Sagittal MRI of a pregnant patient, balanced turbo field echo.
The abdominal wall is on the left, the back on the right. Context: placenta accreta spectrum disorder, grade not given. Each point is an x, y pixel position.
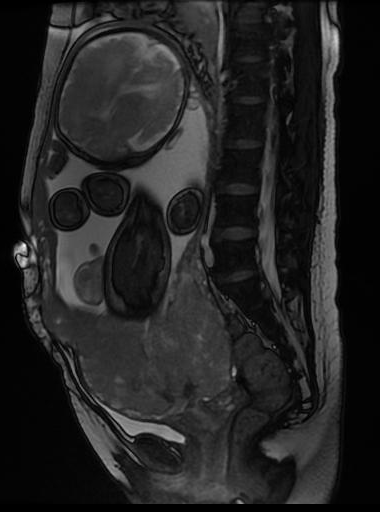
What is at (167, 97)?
Fetal brain.
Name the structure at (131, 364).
Placenta.
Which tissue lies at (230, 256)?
Maternal vertebral body.
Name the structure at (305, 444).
Subcutaneous fat.
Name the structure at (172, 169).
Amniotic fluid.